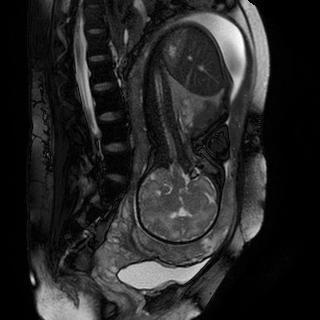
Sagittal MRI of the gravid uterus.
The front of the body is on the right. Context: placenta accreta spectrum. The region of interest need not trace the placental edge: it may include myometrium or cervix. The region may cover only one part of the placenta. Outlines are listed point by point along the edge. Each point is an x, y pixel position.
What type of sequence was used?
Balanced turbo field echo.
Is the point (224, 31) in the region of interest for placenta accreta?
No.
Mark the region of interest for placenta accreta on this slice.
Region of interest for placenta accreta: outline (142, 53) (130, 74) (129, 98) (135, 149) (132, 183) (105, 231) (105, 241) (96, 253) (98, 264) (104, 272) (116, 272) (152, 257) (168, 265) (189, 266) (197, 263) (222, 244) (233, 216) (231, 176) (216, 227) (206, 237) (192, 244) (163, 244) (148, 236) (135, 223) (133, 196) (146, 160) (146, 133) (140, 107).